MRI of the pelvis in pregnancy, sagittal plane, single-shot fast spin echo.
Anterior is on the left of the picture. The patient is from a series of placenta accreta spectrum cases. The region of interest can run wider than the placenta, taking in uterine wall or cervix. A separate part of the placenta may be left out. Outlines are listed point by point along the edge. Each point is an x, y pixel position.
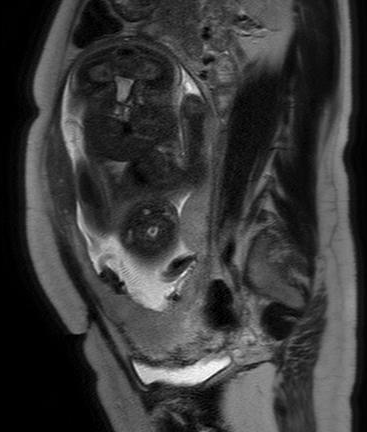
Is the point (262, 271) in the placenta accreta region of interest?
No, it is outside.
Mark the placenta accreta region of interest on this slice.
Placenta accreta region of interest: outline 206,182 214,186 200,313 212,331 223,334 221,348 207,360 187,365 156,364 137,353 122,329 103,313 65,228 66,214 83,241 86,258 99,281 148,312 163,312 181,299 198,257 198,250 184,240 183,209 193,192.